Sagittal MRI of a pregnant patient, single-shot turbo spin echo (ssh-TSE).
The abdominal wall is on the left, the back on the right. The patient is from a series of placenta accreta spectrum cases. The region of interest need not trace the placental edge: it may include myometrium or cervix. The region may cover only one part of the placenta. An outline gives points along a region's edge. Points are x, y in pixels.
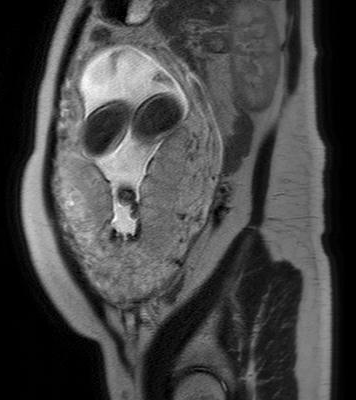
- The region of interest for placenta accreta fills about 12% of the picture.
Region of interest for placenta accreta: outline 209,115 220,139 219,174 205,219 162,290 136,303 117,305 98,292 58,225 51,167 58,157 79,157 98,173 111,195 105,229 121,245 139,236 140,186 154,153 175,130.